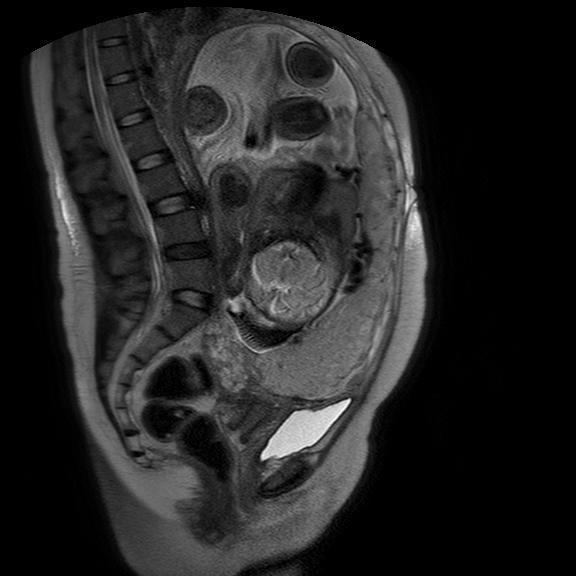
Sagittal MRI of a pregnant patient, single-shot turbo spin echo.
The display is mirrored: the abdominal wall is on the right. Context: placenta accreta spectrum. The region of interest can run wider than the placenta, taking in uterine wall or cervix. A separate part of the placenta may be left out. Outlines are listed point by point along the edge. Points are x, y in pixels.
Position of the region of interest for placenta accreta: outline (370, 99) (356, 132) (370, 264) (319, 323) (267, 354) (246, 353) (219, 310) (206, 335) (225, 385) (247, 389) (220, 406) (228, 436) (244, 449) (290, 404) (329, 403) (354, 391) (392, 313) (403, 183) (390, 122).
The region takes up about 6% of the picture's area. It spans about 60% of the picture's height.